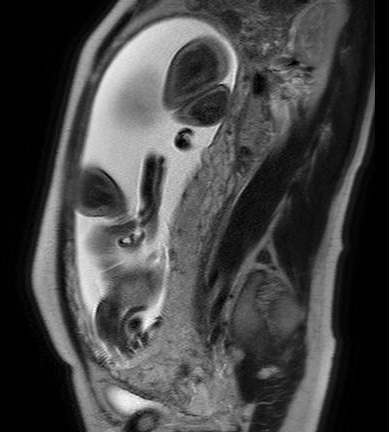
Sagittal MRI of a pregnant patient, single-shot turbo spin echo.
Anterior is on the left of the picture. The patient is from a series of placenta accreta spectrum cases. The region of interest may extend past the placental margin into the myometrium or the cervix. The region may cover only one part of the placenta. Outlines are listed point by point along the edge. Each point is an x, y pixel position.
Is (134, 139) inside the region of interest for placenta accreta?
No.
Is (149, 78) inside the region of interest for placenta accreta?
No, it is outside.
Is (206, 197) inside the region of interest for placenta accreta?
Yes.
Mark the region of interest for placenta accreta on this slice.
Region of interest for placenta accreta: outline 220,143 233,144 234,187 208,247 197,285 208,364 197,389 184,404 149,396 125,384 112,375 110,365 137,356 159,332 168,313 173,240 182,197.